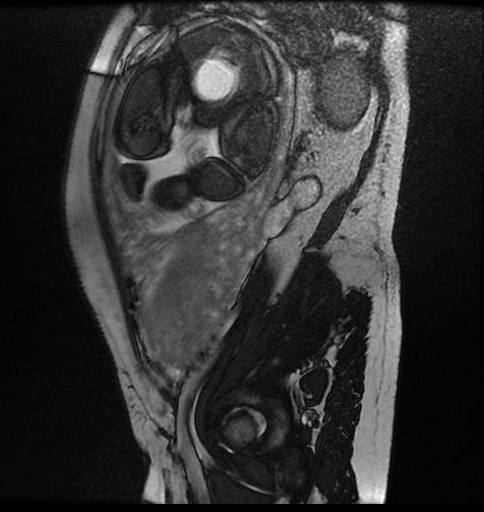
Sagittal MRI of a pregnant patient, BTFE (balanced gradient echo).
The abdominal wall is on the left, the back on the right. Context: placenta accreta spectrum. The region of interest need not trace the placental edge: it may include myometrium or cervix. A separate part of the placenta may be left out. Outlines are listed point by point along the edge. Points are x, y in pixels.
At its thickest the placental region of interest measures about 45% of its long extent. It fills about 5% of the picture.
Placental region of interest: outline 236,204 263,208 251,253 212,339 188,372 171,380 145,356 133,318 147,265 184,227.